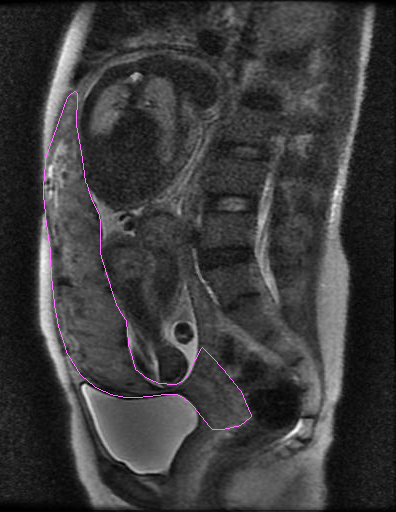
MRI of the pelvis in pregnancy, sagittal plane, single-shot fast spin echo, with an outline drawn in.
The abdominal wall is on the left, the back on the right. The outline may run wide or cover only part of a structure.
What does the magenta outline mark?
The placental region of interest. It spans about 65% of the picture's height.